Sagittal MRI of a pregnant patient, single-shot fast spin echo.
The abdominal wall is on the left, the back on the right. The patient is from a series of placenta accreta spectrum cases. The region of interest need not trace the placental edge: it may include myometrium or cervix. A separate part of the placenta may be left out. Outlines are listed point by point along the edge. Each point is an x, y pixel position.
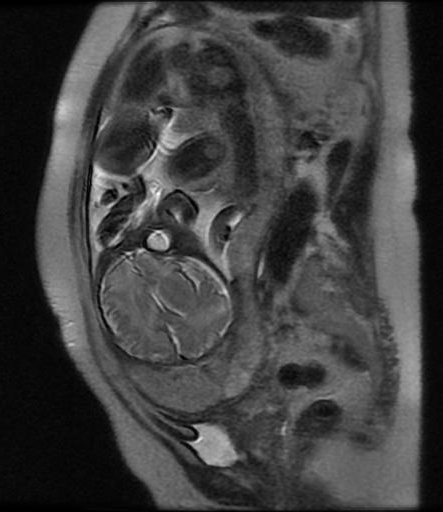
Measurements: The region of interest for placenta accreta spans about 75% of the picture's height.
Position of the region of interest for placenta accreta: outline 235,41 258,60 273,82 286,127 283,183 272,224 255,257 256,307 266,331 267,349 256,377 242,396 224,410 194,418 156,405 130,383 117,358 150,368 204,368 237,327 238,296 230,268 232,242 259,196 261,162 251,119 251,89.